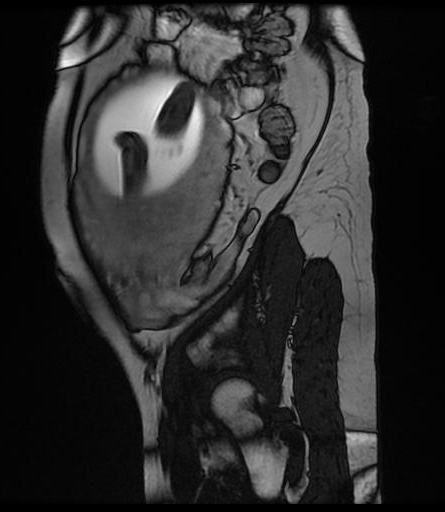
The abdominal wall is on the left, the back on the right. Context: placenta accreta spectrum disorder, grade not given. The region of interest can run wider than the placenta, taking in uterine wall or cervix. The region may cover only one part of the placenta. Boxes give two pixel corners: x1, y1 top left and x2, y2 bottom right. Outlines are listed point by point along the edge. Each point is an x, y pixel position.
Sagittal MRI of a pregnant patient, balanced steady-state free precession, slices from one side toward the other.
Image 1: placental region of interest, box x1=76 y1=170 x2=210 y2=270.
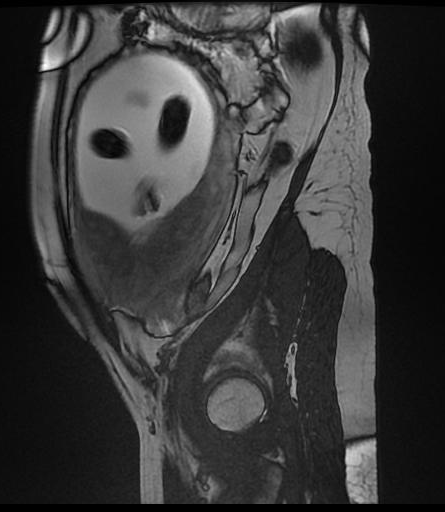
Image 2: region of interest, outline 221,143 236,170 237,191 210,256 194,278 180,325 175,332 158,334 149,332 122,307 105,310 91,296 81,270 80,204 116,221 135,242 143,243 199,183.
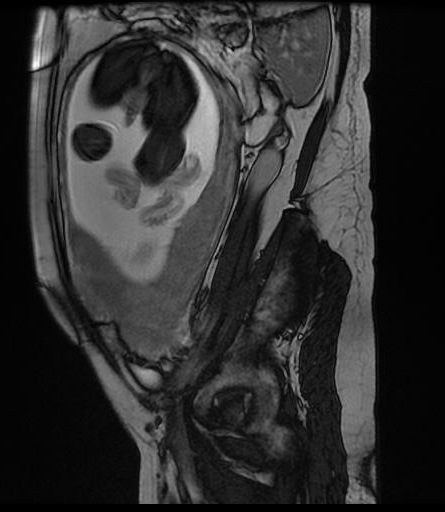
Image 3: region of interest, outline 223,88 240,118 240,169 217,245 200,281 190,341 180,354 167,359 139,360 126,349 115,324 95,318 82,302 68,271 66,219 85,230 134,283 158,280 179,224 208,189 215,171.
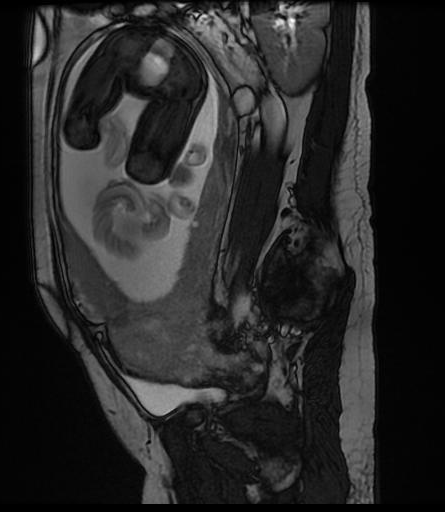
Image 4: region of interest, outline 217,159 225,179 227,206 212,286 211,335 220,348 251,350 262,371 246,390 146,382 130,375 120,362 107,324 94,322 71,296 56,202 75,237 120,291 130,299 152,304 175,290 194,214.
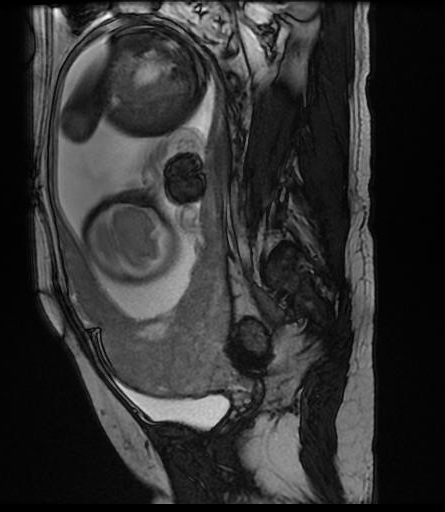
Image 5: region of interest, outline 214,154 224,207 226,350 233,368 259,378 263,389 243,405 216,392 167,398 128,390 108,363 99,332 84,326 73,306 59,256 55,208 106,298 122,313 145,320 168,312 187,291 202,254 201,205.
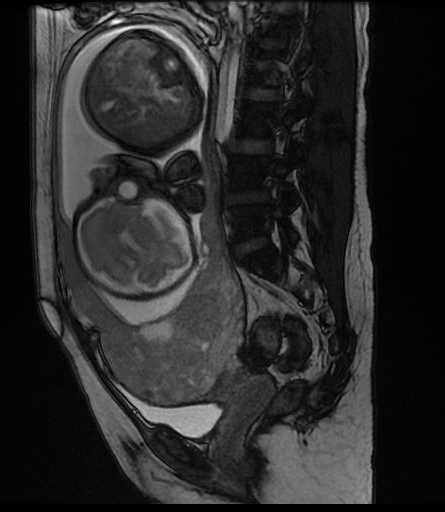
Image 6: region of interest, outline 213,196 226,249 244,289 241,360 269,373 274,383 267,404 238,420 232,420 215,401 152,404 111,379 102,360 98,333 73,311 60,269 58,215 67,225 84,279 111,312 128,323 161,324 193,287 201,260 201,221.
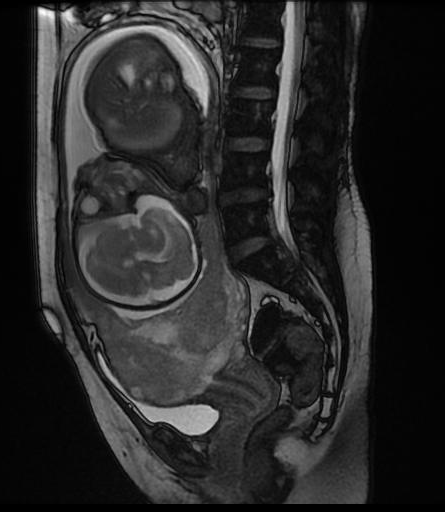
Image 7: region of interest, outline 215,204 222,228 222,253 247,283 250,315 246,348 281,386 279,400 258,418 242,419 203,404 163,406 131,396 114,371 94,322 79,316 75,293 64,271 68,244 81,289 92,301 124,322 166,315 188,301 208,275 209,259 201,238.
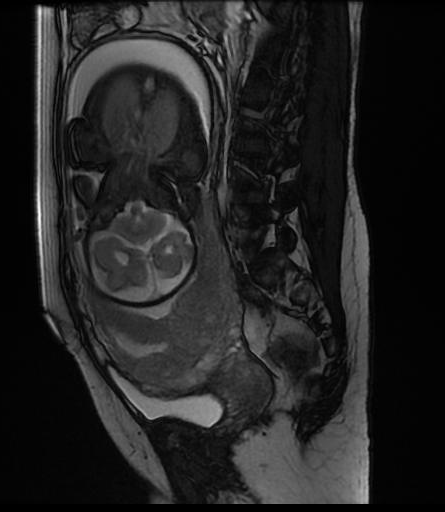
Image 8: region of interest, outline 214,191 238,288 243,346 272,386 267,399 237,408 206,392 165,402 139,391 112,365 76,285 76,268 108,306 155,320 166,316 199,274 199,213.
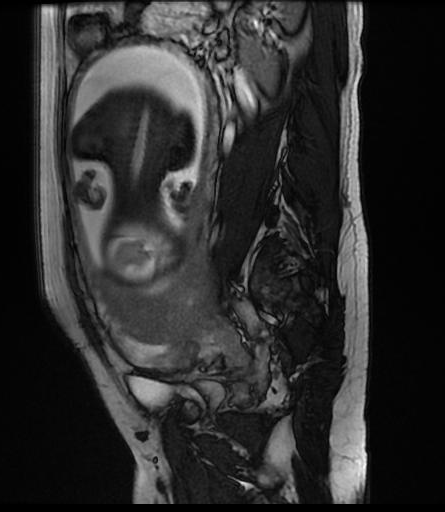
Image 9: region of interest, outline 204,185 205,250 247,372 141,372 122,359 102,329 89,264 130,290 164,289 185,260 191,215.
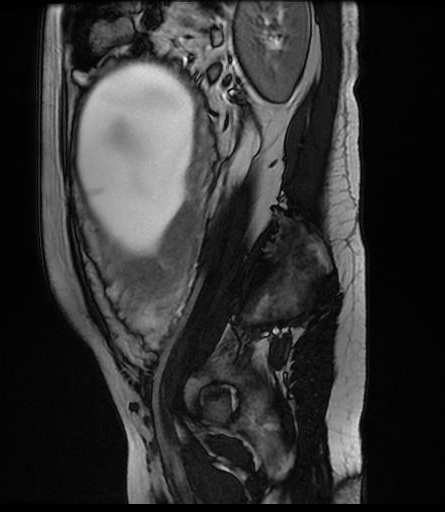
Image 10: region of interest, outline 205,133 207,184 194,277 177,317 157,347 126,324 109,299 86,240 82,202 116,249 125,254 157,255 161,237 189,189.